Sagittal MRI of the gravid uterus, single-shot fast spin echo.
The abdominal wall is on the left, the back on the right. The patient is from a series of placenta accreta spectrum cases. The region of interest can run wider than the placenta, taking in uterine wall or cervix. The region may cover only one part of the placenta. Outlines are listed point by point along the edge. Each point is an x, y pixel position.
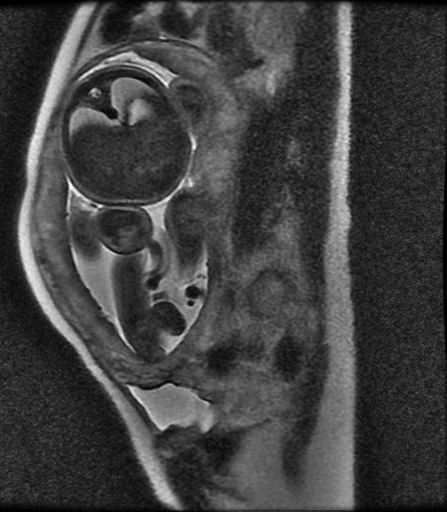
{"region of interest for placenta accreta": "outline 174,43 208,56 233,83 243,111 242,161 224,292 185,363 162,383 141,388 126,380 90,345 73,319 51,278 34,210 52,132 64,181 70,253 90,298 123,347 139,361 159,362 180,345 209,293 208,208 195,165 213,129 216,105 206,83 139,52"}
The region fills about 7% of the picture.